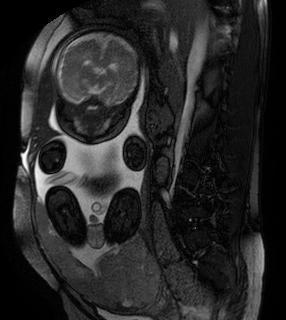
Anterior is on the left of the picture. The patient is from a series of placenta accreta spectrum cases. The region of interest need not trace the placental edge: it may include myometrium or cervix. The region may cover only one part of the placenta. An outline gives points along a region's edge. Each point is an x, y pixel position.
Placental MRI, sagittal, balanced steady-state free precession.
Placenta accreta region of interest: outline (148, 181) (152, 241) (172, 300) (171, 310) (155, 317) (119, 313) (89, 301) (55, 268) (38, 238) (35, 223) (37, 197) (53, 233) (81, 265) (97, 274) (105, 257) (117, 253) (141, 231).
The region fills about 8% of the picture. It spans about 40% of the picture's height.